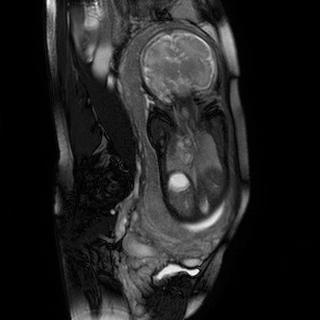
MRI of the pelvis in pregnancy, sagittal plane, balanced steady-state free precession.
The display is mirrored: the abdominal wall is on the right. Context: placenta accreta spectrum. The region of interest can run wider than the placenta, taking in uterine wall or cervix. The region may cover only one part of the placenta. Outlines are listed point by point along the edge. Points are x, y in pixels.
Position of the region of interest for placenta accreta: outline (183, 18) (169, 18) (153, 23) (129, 40) (117, 80) (141, 154) (143, 177) (135, 202) (142, 233) (161, 252) (175, 257) (188, 267) (194, 267) (204, 262) (189, 236) (173, 221) (162, 201) (155, 155) (146, 139) (144, 97) (136, 69) (139, 47) (151, 30) (166, 25) (185, 25) (202, 36) (202, 30) (197, 25).
From top to bottom the region covers roughly 80% of the picture. At its thickest the region measures about 15% of its long extent.